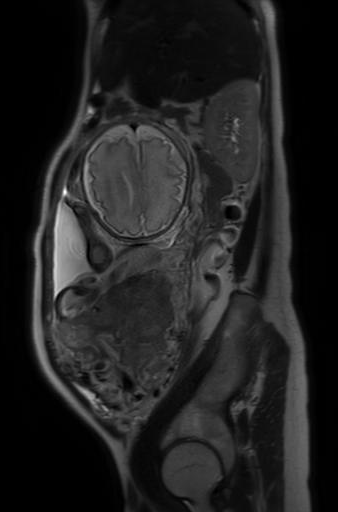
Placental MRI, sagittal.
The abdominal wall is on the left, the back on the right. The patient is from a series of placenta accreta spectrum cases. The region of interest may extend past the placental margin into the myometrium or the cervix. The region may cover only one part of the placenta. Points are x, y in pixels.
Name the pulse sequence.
Single-shot fast spin echo.
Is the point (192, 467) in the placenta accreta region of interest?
No, it lies outside the region.
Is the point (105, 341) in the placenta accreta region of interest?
Yes.